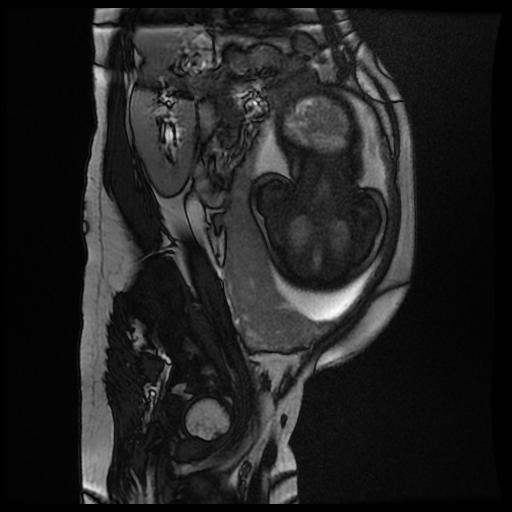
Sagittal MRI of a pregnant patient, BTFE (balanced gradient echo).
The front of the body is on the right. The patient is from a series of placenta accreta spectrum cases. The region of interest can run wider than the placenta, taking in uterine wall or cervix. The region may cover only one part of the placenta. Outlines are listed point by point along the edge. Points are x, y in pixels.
Placental region of interest: outline (248, 150) (234, 172) (228, 199) (225, 288) (248, 355) (272, 350) (291, 355) (321, 340) (334, 323) (320, 323) (297, 312) (271, 279) (246, 200).
From top to bottom the region covers roughly 40% of the picture.